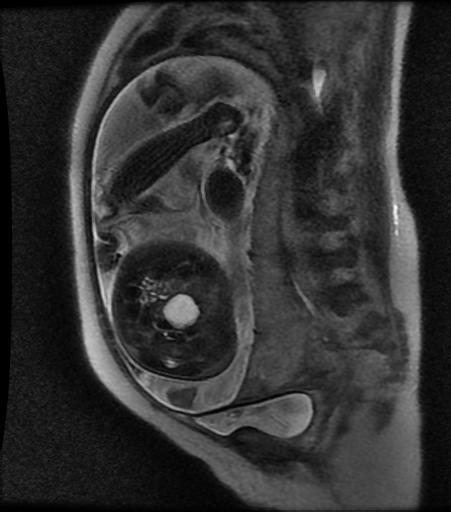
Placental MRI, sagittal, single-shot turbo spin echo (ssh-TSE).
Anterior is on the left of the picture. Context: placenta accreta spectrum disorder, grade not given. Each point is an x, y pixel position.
{"iliopsoas muscle": "(318, 139)", "paraspinal muscle": "(366, 194)", "myometrium": "(255, 389)", "subcutaneous fat": "(392, 448)"}